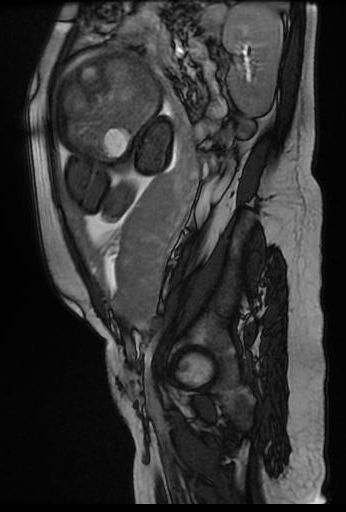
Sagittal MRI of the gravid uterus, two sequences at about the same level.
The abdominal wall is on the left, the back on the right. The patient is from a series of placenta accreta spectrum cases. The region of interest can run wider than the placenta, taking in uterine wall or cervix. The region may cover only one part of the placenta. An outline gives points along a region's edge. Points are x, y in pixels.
Image 1, balanced turbo field echo: placental region of interest, outline 181,169 197,171 195,193 144,331 118,316 112,306 119,289 115,264 124,221 159,175.
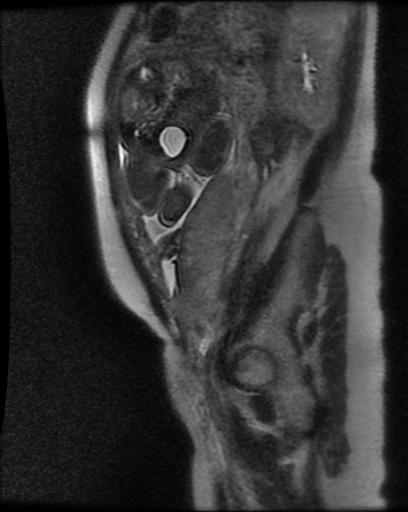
Image 2, single-shot TSE: region of interest, outline 248,161 257,161 259,189 224,314 212,341 198,352 169,322 161,302 177,296 189,213 217,176.